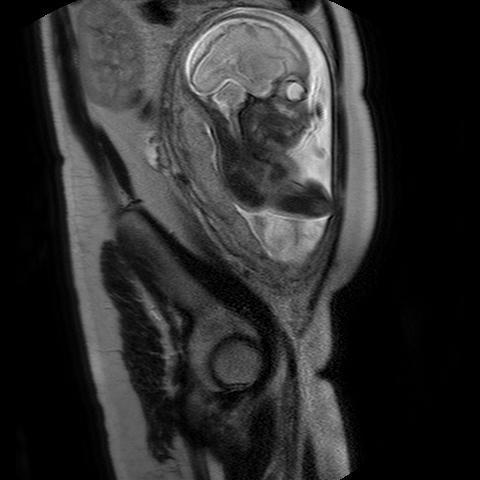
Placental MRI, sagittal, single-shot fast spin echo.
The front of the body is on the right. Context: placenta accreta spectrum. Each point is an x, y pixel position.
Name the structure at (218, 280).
Iliopsoas muscle.
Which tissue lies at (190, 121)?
Placenta.
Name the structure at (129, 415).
Subcutaneous fat.
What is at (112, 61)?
Maternal kidney.
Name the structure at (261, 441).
Hip or thigh muscle.